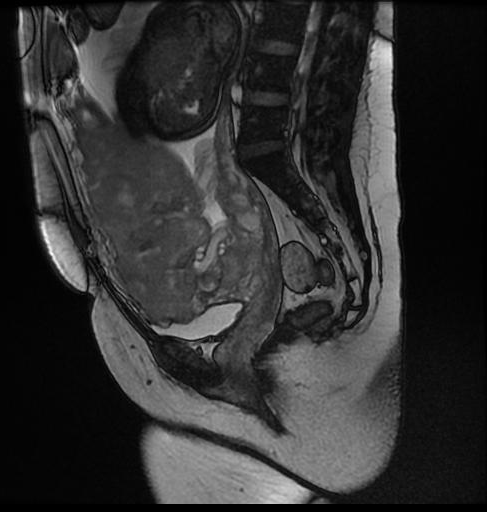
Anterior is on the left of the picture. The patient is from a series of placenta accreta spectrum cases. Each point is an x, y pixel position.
Placental MRI, sagittal, balanced turbo field echo.
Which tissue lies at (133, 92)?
Fetal trunk.
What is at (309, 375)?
Subcutaneous fat.
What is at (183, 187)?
Placenta.
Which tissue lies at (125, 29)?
Amniotic fluid.